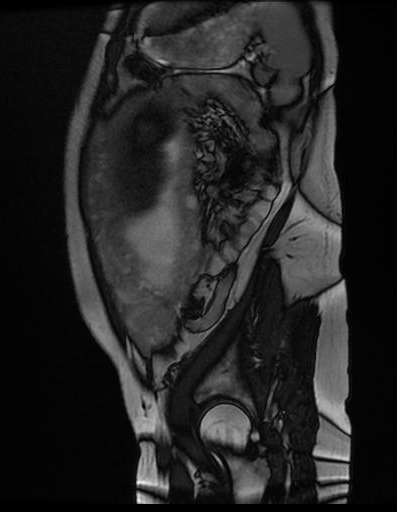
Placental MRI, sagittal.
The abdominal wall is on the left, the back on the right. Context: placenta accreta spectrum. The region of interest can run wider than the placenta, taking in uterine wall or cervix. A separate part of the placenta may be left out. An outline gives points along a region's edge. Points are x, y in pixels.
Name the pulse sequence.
Balanced steady-state free precession.
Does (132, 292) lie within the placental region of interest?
Yes.
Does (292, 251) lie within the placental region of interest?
No, it is outside.
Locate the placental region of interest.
Placental region of interest: outline (101, 133) (121, 234) (138, 253) (141, 273) (163, 288) (172, 283) (181, 244) (174, 186) (180, 148) (190, 133) (192, 139) (200, 262) (171, 338) (146, 352) (127, 330) (105, 282) (87, 194) (87, 145).